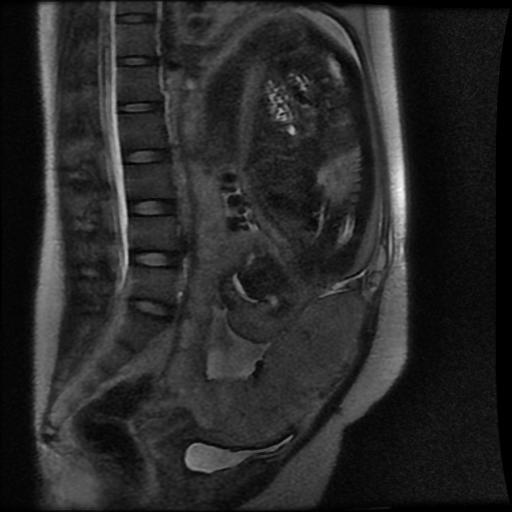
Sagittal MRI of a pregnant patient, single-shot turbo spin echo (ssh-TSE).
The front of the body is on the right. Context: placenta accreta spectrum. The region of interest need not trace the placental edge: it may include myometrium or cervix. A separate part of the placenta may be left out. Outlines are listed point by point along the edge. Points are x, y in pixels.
The region of interest for placenta accreta fills about 10% of the picture. It spans about 75% of the picture's height.
Position of the region of interest for placenta accreta: outline 188,74 181,95 182,144 194,194 187,303 174,347 134,419 147,450 157,455 193,442 236,450 275,443 339,387 366,320 364,302 352,294 328,294 268,347 251,379 204,378 214,284 246,240 220,228 221,203 199,159 197,87.